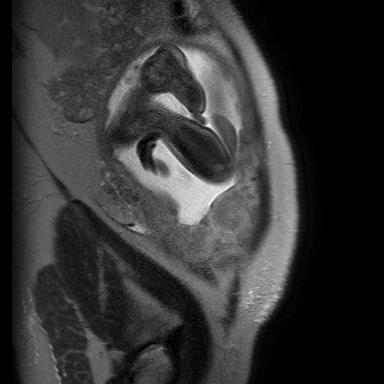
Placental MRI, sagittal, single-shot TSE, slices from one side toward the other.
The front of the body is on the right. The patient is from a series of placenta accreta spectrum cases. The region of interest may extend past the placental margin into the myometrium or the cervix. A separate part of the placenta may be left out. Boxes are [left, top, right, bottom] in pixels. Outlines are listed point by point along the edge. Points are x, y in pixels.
Image 1: placental region of interest, box [142, 180, 260, 268].
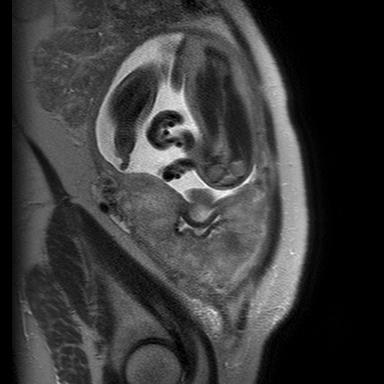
Image 2: region of interest, outline 97,158 105,186 144,252 183,292 212,305 233,297 261,266 276,218 272,173 234,193 216,233 198,240 176,233 173,219 180,204 167,183 147,173 119,173.
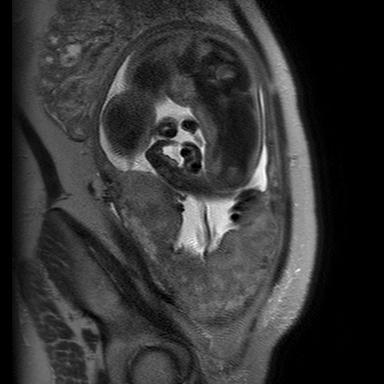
Image 3: region of interest, outline 98,163 117,210 169,293 203,325 224,326 245,312 264,284 278,247 281,218 270,195 262,194 244,214 241,228 231,230 220,247 202,260 193,253 172,252 179,217 166,183 149,173 123,172.
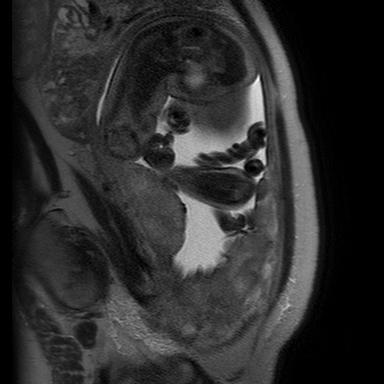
Image 4: region of interest, outline 99,156 110,185 137,224 156,328 175,344 188,346 213,347 232,337 274,290 279,224 268,177 261,179 245,239 223,268 205,279 183,283 170,265 184,223 179,200 150,171.
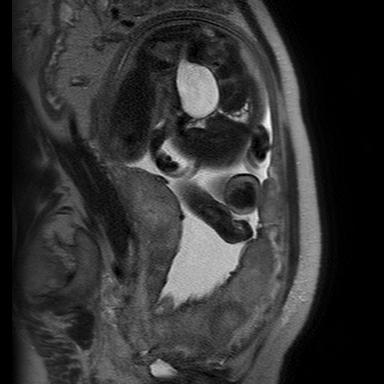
Image 5: region of interest, outline 123,167 109,167 123,197 136,250 122,306 122,328 133,357 139,361 159,356 209,359 238,352 266,325 285,292 289,206 280,174 270,176 262,193 266,236 252,244 221,293 208,306 185,306 175,314 156,317 151,315 152,306 174,257 181,214 162,181.
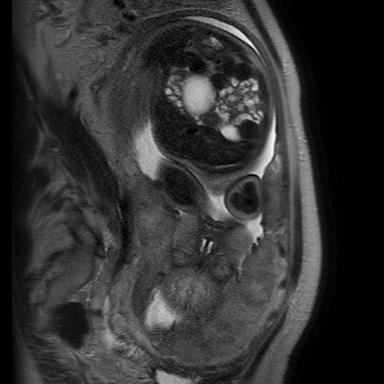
Image 6: region of interest, outline 133,176 136,208 127,255 111,291 112,328 162,372 209,375 241,368 284,306 288,230 264,239 210,321 148,333 142,311 162,275 176,221 155,190.
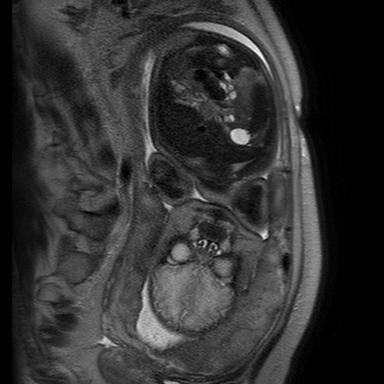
Image 7: region of interest, outline 137,177 134,208 124,248 106,284 102,317 105,333 159,375 175,379 229,376 249,360 274,327 282,293 280,258 274,242 272,238 265,242 250,286 239,306 223,323 169,352 155,354 143,344 134,329 163,209 149,183.
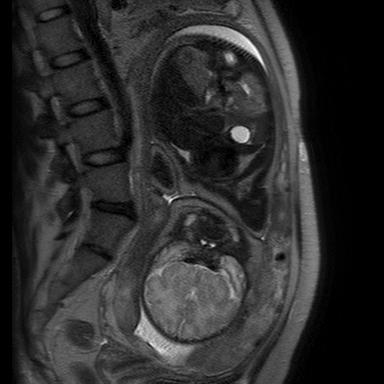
Image 8: region of interest, outline 141,174 142,216 138,231 102,290 101,307 105,336 131,350 103,346 100,374 112,383 146,383 157,379 207,379 233,369 246,360 270,331 279,305 275,272 266,245 261,269 241,318 220,339 192,352 183,369 162,366 145,341 135,337 132,331 139,315 136,293 145,251 168,214.
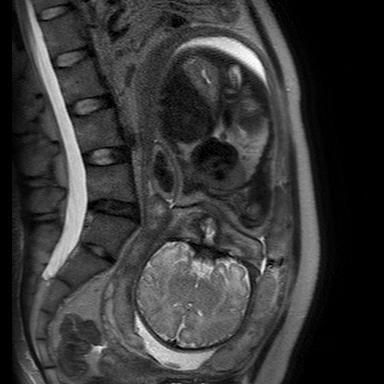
Image 9: region of interest, outline 146,191 143,226 111,274 100,302 101,326 111,347 99,362 108,379 125,383 225,375 246,361 263,341 278,312 280,293 276,282 269,268 242,329 200,368 168,370 155,364 144,353 138,337 132,313 131,285 168,212 165,202.
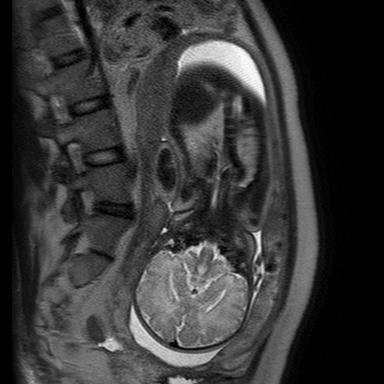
Image 10: region of interest, outline 148,197 143,220 112,295 110,324 124,344 170,368 176,370 236,369 247,361 271,319 280,296 281,274 278,272 265,272 261,280 259,295 249,316 245,331 206,364 181,368 160,361 133,341 127,323 129,301 145,253 166,215 160,200 153,205.